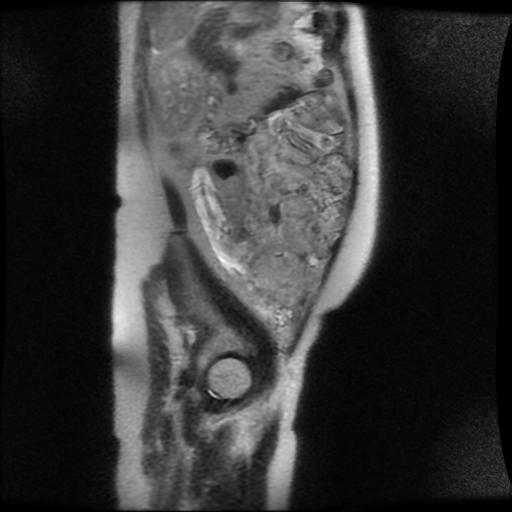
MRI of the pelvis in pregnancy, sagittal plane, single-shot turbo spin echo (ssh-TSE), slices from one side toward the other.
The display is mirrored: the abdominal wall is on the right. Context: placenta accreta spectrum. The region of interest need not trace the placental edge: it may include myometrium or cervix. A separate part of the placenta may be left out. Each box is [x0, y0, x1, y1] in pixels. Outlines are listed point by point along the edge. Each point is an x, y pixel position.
Image 1: placenta accreta region of interest, box [243, 93, 352, 314].
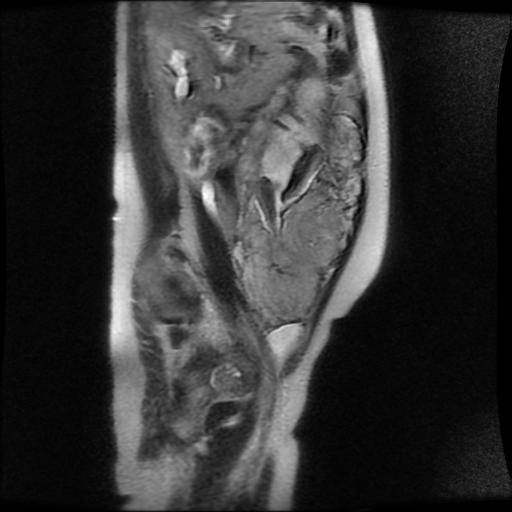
Image 2: region of interest, outline 271,97 255,119 246,143 237,191 242,227 237,268 256,322 264,331 306,319 336,273 358,195 358,152 355,141 346,137 327,155 320,174 289,210 280,229 269,235 261,228 250,191 275,103.
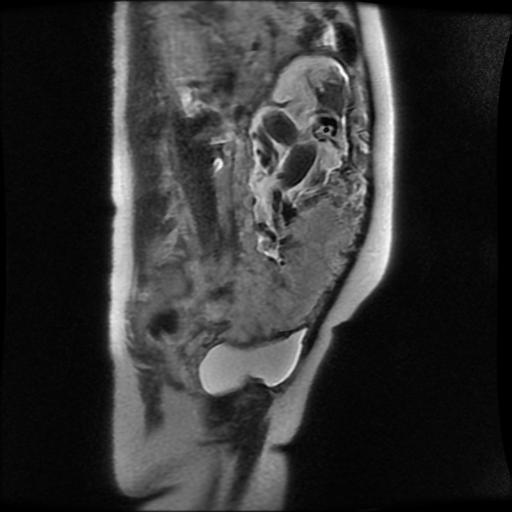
Image 3: region of interest, outline 244,129 234,165 231,311 225,344 251,348 286,339 319,313 356,237 364,197 355,150 336,173 336,185 311,201 287,227 280,259 263,256 252,225 252,196 247,184 251,158.
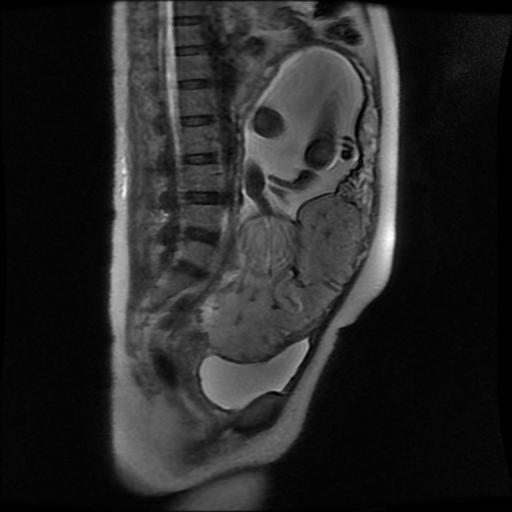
Image 4: region of interest, outline 352,186 302,207 298,253 271,289 228,289 193,306 170,341 170,356 193,368 213,355 261,361 312,331 349,281 370,237 368,200.
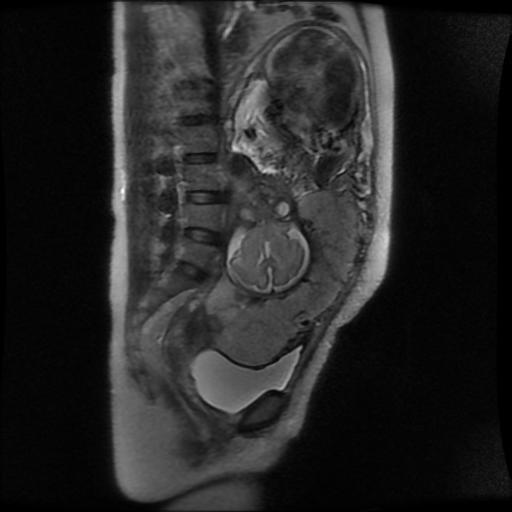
Image 5: region of interest, outline 366,156 316,191 304,192 298,202 302,224 314,246 314,269 302,287 276,302 248,302 230,286 221,269 183,302 166,346 188,366 200,352 211,348 237,364 256,369 296,348 334,304 363,247 369,200.
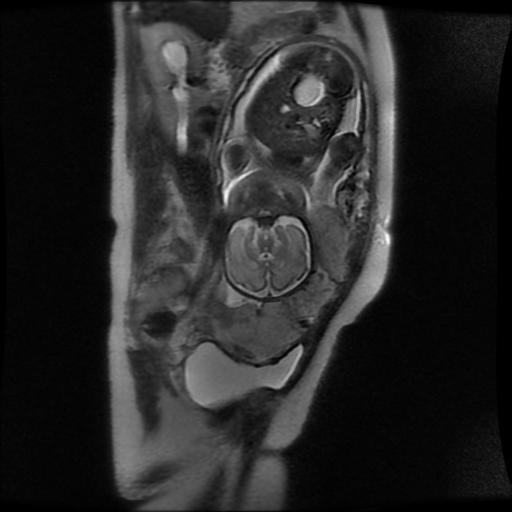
Image 6: region of interest, outline 362,163 340,190 336,208 313,211 314,268 295,294 267,305 229,308 219,296 221,266 216,260 175,327 172,346 192,352 200,343 210,341 238,361 256,365 277,363 286,355 327,311 358,256 368,201 368,179.
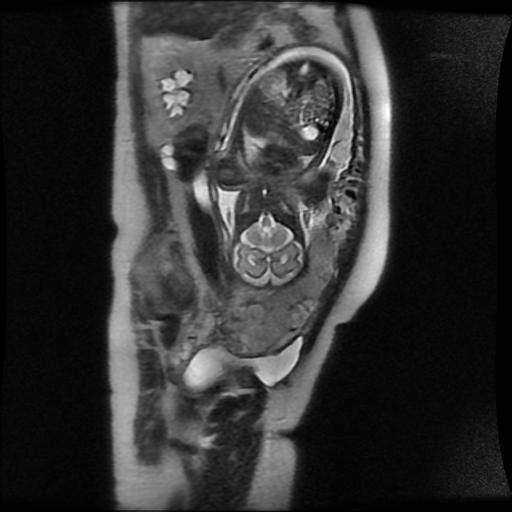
Image 7: region of interest, outline 355,191 348,195 334,223 310,235 311,259 289,290 253,294 223,269 213,320 206,333 208,345 242,358 275,355 310,323 347,261.
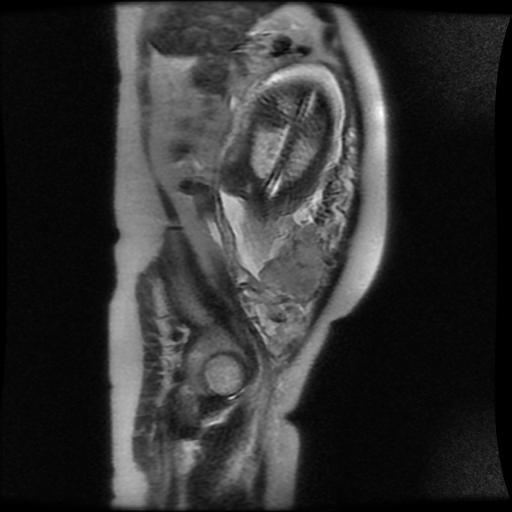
Image 8: region of interest, outline 338,204 304,227 283,254 265,264 258,279 251,277 229,246 225,247 227,273 241,306 266,339 297,331 312,308 335,250 341,219.
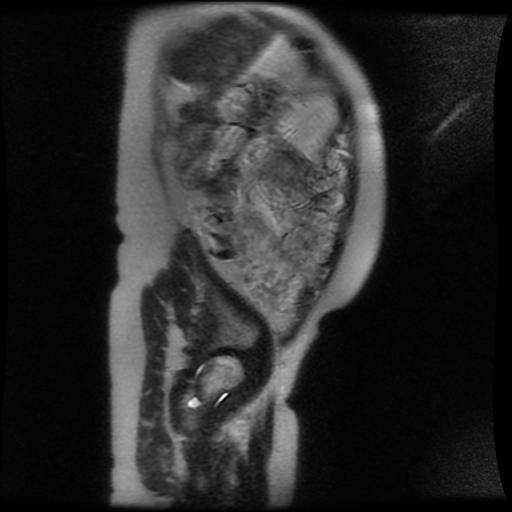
Image 9: region of interest, outline 341,181 320,199 308,218 285,235 268,230 261,215 246,204 232,214 235,249 265,303 290,305 324,265 338,238.